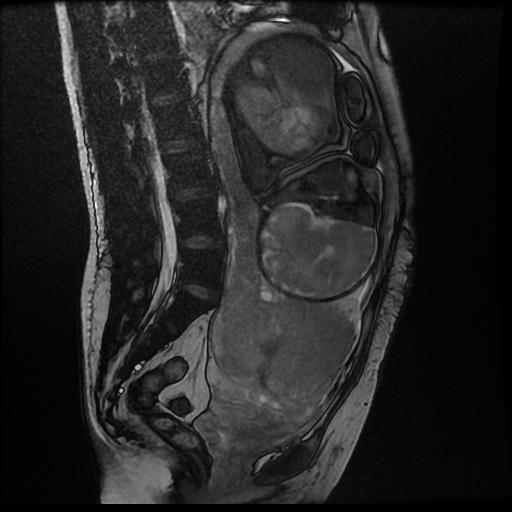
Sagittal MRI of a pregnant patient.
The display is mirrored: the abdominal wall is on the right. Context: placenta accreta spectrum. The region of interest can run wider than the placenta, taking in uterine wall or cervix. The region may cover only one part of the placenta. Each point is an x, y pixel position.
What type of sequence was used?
Balanced SSFP.
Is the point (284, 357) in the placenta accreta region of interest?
Yes.
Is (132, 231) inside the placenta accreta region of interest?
No, it lies outside the region.